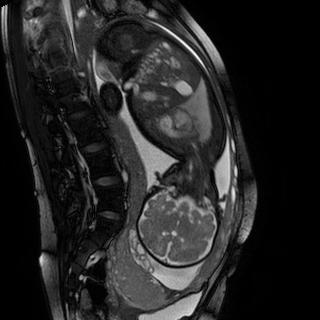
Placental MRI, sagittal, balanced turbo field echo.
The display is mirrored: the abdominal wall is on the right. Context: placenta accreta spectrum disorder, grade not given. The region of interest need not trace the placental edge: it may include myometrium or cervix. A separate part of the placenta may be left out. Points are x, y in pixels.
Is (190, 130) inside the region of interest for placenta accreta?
No, it lies outside the region.
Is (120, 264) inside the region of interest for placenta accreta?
Yes, it lies within the region.